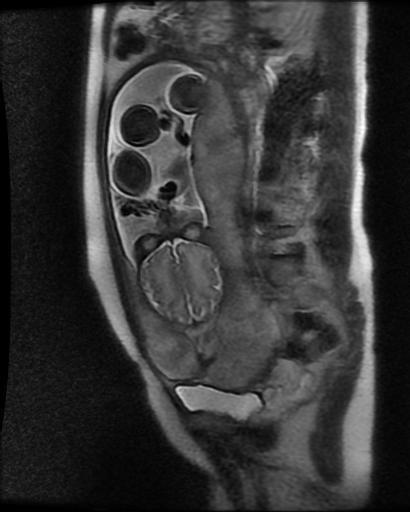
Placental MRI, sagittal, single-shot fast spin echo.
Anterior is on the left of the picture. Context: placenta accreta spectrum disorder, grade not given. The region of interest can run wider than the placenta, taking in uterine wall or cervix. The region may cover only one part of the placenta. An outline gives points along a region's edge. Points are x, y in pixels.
Position of the placental region of interest: outline 215,78 241,110 246,134 241,183 250,253 280,326 281,350 300,369 294,384 286,388 254,384 229,388 198,373 170,380 158,373 127,311 122,260 141,300 158,322 188,337 198,359 209,364 217,354 227,278 193,172 196,123 210,104.
From top to bottom the region covers roughly 60% of the picture. It fills about 9% of the picture.